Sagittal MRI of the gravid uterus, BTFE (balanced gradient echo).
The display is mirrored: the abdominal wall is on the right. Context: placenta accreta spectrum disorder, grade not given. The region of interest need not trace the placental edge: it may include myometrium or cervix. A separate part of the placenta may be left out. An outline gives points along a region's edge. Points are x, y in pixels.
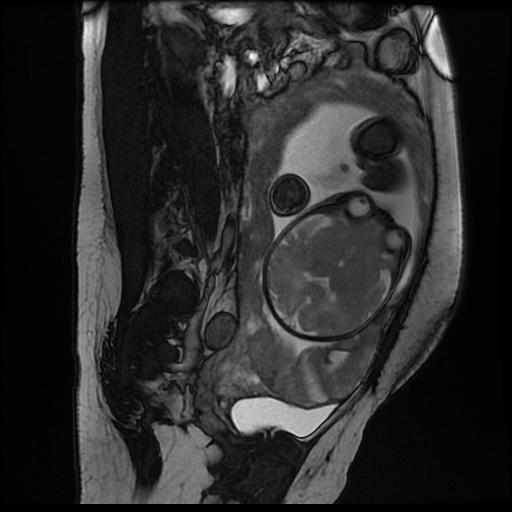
The region of interest for placenta accreta takes up about 7% of the picture's area.
{"region of interest for placenta accreta": "outline 325,85 288,91 248,120 236,251 239,303 231,342 209,359 209,381 224,407 240,398 276,397 306,407 341,399 370,361 397,297 361,334 325,349 304,348 294,359 292,346 269,329 260,310 257,271 272,232 266,203 281,140"}